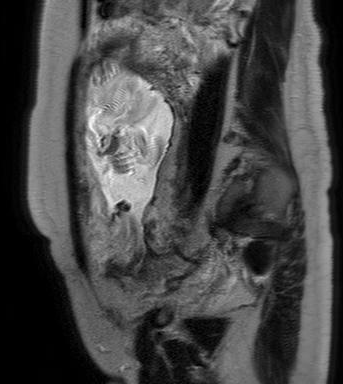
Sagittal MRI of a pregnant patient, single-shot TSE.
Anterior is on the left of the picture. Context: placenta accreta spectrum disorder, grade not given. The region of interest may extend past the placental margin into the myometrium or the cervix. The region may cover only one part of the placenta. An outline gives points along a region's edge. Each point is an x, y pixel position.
Placenta accreta region of interest: outline 177,112 184,136 185,205 203,234 201,254 163,294 136,297 102,278 86,248 79,209 80,144 101,183 106,215 111,219 132,214 143,233 145,211.
The region fills about 8% of the picture. It spans about 50% of the picture's height.